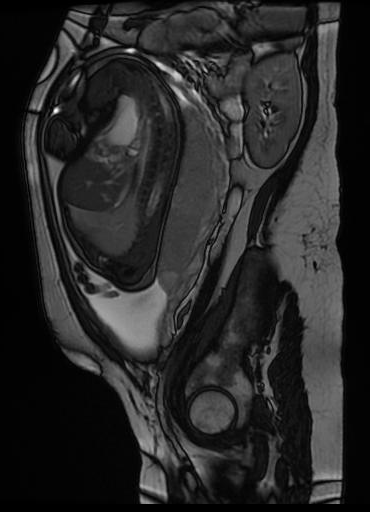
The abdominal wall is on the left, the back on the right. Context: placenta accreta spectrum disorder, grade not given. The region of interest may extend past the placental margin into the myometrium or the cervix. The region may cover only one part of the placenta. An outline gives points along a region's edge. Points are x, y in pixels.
Sagittal MRI of a pregnant patient, balanced turbo field echo.
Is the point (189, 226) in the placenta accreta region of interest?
Yes.
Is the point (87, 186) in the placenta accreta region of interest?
No, it is outside.
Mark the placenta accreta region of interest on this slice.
Placenta accreta region of interest: outline 187,85 215,115 227,181 199,275 169,311 158,261 185,154.